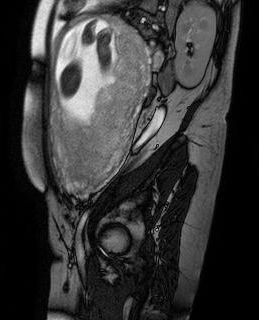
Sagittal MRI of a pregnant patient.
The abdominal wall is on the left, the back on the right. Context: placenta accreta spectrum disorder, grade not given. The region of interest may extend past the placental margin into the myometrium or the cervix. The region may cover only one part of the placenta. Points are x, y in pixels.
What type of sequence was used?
Balanced turbo field echo.
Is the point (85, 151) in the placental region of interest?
Yes.
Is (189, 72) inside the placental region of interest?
No, it is outside.
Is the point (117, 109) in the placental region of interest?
Yes, it is inside.